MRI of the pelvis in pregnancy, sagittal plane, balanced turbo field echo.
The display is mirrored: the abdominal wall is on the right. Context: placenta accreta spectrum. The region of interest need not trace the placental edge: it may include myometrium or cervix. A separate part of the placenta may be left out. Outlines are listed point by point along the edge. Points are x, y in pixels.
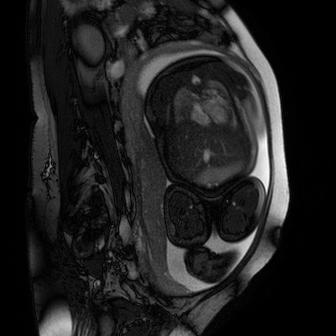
At its thickest the placental region of interest measures about 20% of its long extent.
Position of the placental region of interest: outline (140, 121) (129, 132) (128, 152) (147, 259) (158, 283) (168, 295) (189, 294) (172, 279) (166, 265) (161, 201) (164, 180) (148, 133).